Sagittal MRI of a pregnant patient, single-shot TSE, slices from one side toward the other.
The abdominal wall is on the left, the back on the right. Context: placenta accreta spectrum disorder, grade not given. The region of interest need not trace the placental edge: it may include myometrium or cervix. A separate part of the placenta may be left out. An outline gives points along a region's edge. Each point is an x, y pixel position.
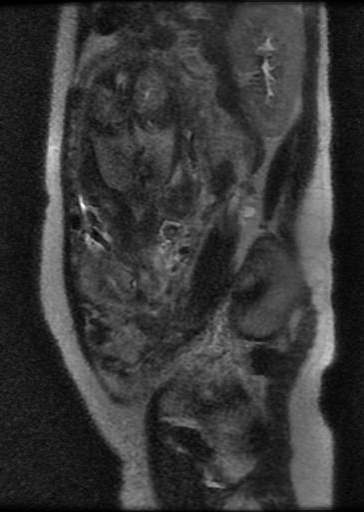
Image 1: placental region of interest, outline (200, 220) (178, 338) (154, 359) (116, 372) (102, 363) (86, 323) (76, 273) (76, 231) (84, 236) (119, 294) (154, 317) (173, 280) (189, 232).
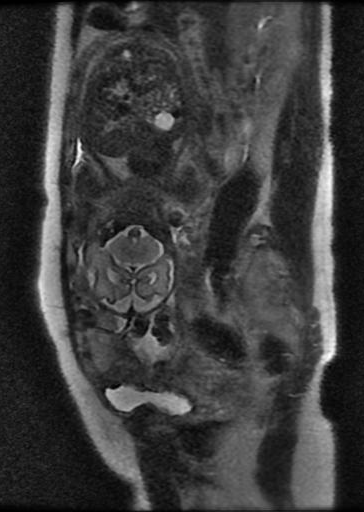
Image 2: region of interest, outline (210, 197) (204, 296) (192, 316) (200, 345) (247, 369) (246, 385) (240, 398) (225, 407) (197, 408) (190, 404) (185, 393) (176, 389) (137, 391) (135, 386) (128, 387) (121, 382) (115, 389) (104, 385) (96, 376) (76, 316) (70, 252) (73, 248) (76, 266) (84, 275) (92, 298) (114, 322) (118, 334) (143, 361) (158, 365) (177, 349) (185, 333) (180, 303) (178, 238).
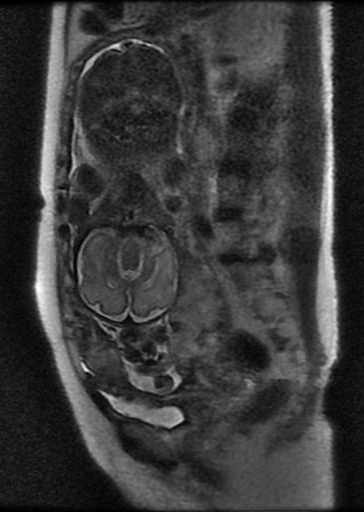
Image 3: region of interest, outline (185, 214) (227, 309) (223, 346) (229, 367) (243, 379) (244, 390) (240, 397) (207, 395) (197, 404) (148, 406) (129, 402) (100, 388) (72, 337) (62, 303) (64, 251) (77, 292) (108, 337) (128, 380) (136, 389) (164, 395) (180, 381) (168, 315) (178, 284) (180, 224).
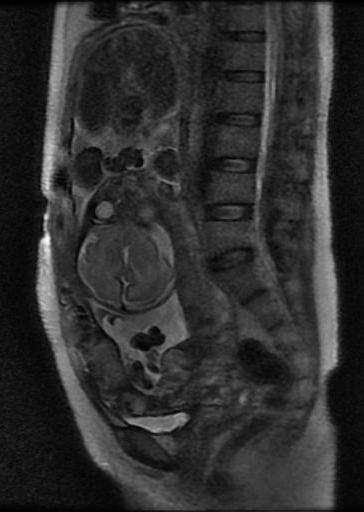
Image 4: region of interest, outline (185, 193) (204, 273) (232, 305) (241, 396) (227, 405) (125, 416) (110, 404) (79, 356) (73, 303) (63, 293) (60, 251) (74, 223) (72, 245) (83, 293) (133, 383) (142, 392) (156, 392) (165, 352) (185, 342) (190, 333) (178, 297) (169, 214) (169, 203).
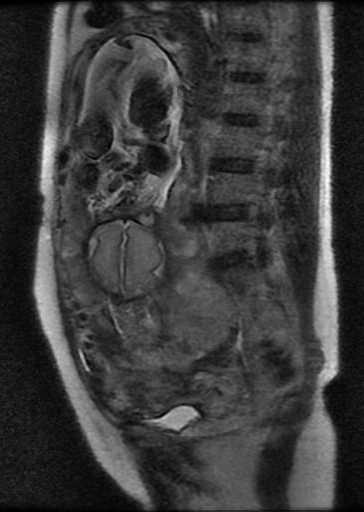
Image 5: region of interest, outline (186, 154) (196, 164) (186, 218) (201, 239) (212, 277) (237, 308) (245, 394) (227, 407) (184, 400) (129, 419) (109, 408) (89, 375) (60, 251) (76, 203) (84, 201) (84, 263) (93, 285) (123, 336) (140, 345) (155, 340) (159, 324) (151, 302) (163, 287) (168, 262) (161, 213).
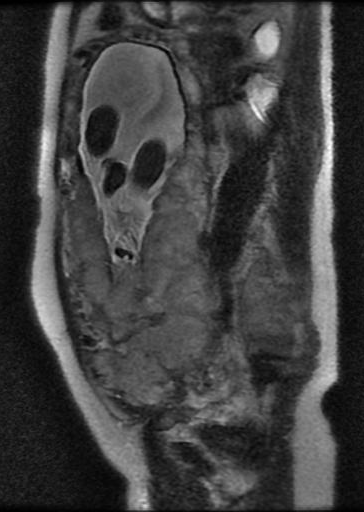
Image 6: region of interest, outline (194, 141) (204, 182) (197, 243) (214, 280) (212, 319) (225, 341) (187, 402) (169, 413) (132, 402) (96, 365) (67, 253) (69, 185) (74, 158) (99, 208) (108, 264) (116, 277) (126, 277) (139, 267) (154, 201) (185, 142).
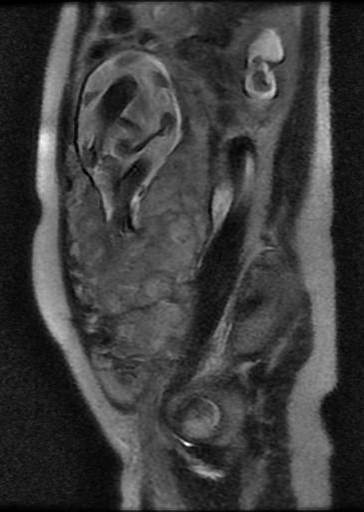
Image 7: region of interest, outline (182, 82) (198, 97) (209, 132) (207, 219) (178, 348) (151, 370) (129, 375) (85, 332) (70, 237) (70, 148) (91, 180) (110, 232) (131, 237) (143, 185) (185, 140) (190, 120).
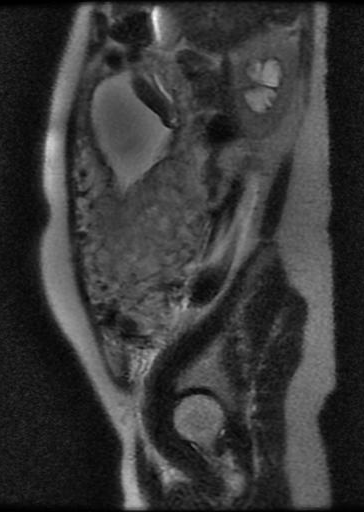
Image 8: region of interest, outline (172, 67) (191, 82) (207, 127) (205, 241) (186, 271) (179, 312) (163, 334) (145, 335) (116, 320) (110, 306) (94, 307) (87, 293) (73, 238) (75, 161) (84, 118) (122, 199) (169, 159) (180, 137).